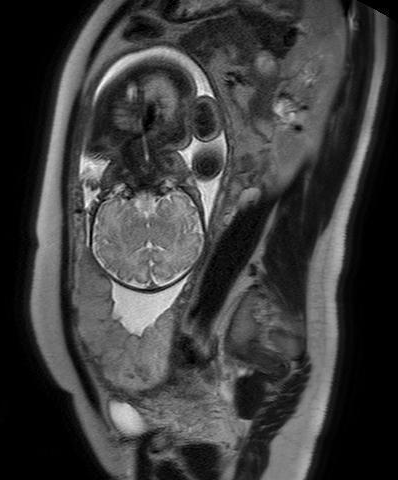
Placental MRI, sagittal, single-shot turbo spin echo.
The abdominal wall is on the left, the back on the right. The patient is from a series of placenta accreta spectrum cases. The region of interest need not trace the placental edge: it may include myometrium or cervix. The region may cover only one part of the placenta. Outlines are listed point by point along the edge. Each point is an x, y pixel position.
Measurements: The placenta accreta region of interest takes up about 4% of the picture's area. It is at most about 35% as thick as it is long.
Placenta accreta region of interest: outline 84,246 93,268 108,281 108,320 117,321 123,333 142,338 162,313 183,303 173,323 168,381 152,395 119,395 80,345 71,313 71,267.